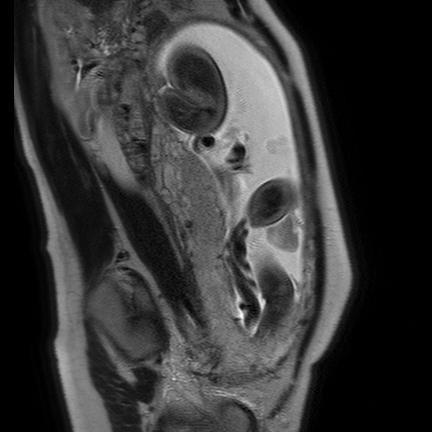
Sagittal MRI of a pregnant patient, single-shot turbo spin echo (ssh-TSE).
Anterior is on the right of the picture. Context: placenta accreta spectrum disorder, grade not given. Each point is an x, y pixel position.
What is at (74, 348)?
Subcutaneous fat.
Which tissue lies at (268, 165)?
Amniotic fluid.
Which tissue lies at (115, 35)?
Maternal bowel.
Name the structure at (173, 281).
Iliopsoas muscle.
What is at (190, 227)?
Placenta.